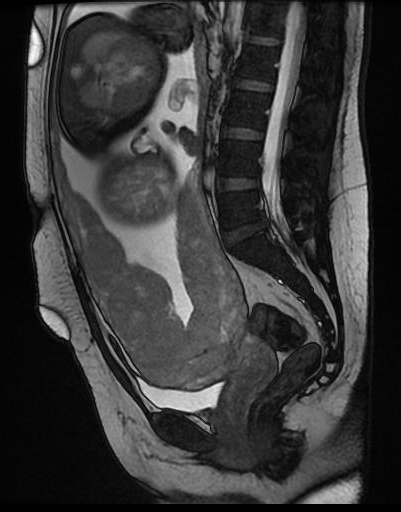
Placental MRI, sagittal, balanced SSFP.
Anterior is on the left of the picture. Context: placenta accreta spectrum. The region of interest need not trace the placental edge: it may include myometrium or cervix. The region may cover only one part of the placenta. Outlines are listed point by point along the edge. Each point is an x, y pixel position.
From top to bottom the region of interest for placenta accreta covers roughly 45% of the picture.
{"region of interest for placenta accreta": "outline 200,168 217,237 243,291 244,335 269,349 277,366 268,379 227,376 200,389 152,386 85,283 59,207 56,171 87,202 126,263 163,280 172,315 185,327 195,310 176,246 177,205"}